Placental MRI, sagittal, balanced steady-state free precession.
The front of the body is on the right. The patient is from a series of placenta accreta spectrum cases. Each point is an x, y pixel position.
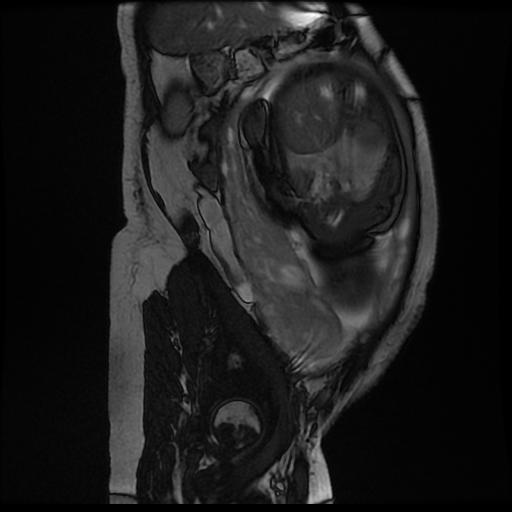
Maternal liver: (226, 35).
Fetal trunk: (367, 134).
Placenta: (271, 247).
Subcutaneous fat: (153, 261).
Gluteal muscle: (152, 478).